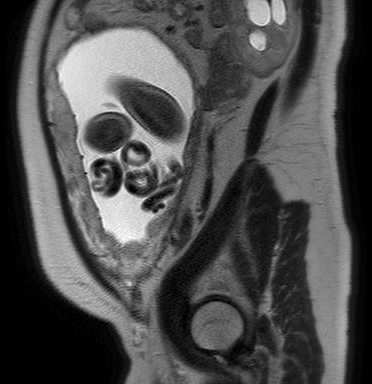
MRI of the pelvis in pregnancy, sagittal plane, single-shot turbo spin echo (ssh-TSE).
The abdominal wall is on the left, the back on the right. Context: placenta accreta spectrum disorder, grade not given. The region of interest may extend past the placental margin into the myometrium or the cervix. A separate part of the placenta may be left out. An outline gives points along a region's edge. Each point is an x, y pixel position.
{"placental region of interest": "outline 52,69 57,90 74,119 75,150 81,160 82,177 87,183 90,199 100,214 99,228 103,234 119,246 128,241 141,244 149,225 173,209 164,249 147,277 124,280 101,265 78,231 66,197 43,102 44,84"}
The region takes up about 5% of the picture's area. It spans about 55% of the picture's height.